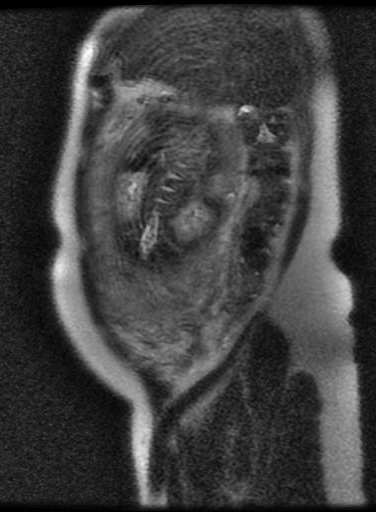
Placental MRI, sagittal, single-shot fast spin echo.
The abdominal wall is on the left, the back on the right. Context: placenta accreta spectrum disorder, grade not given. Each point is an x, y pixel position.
Position of the maternal liver: (239, 36).
Position of the subcutaneous fat: (305, 281).
Position of the placenta: (136, 313) and (190, 324).
Position of the hip or thigh muscle: (202, 458).
Position of the gluteal muscle: (294, 465).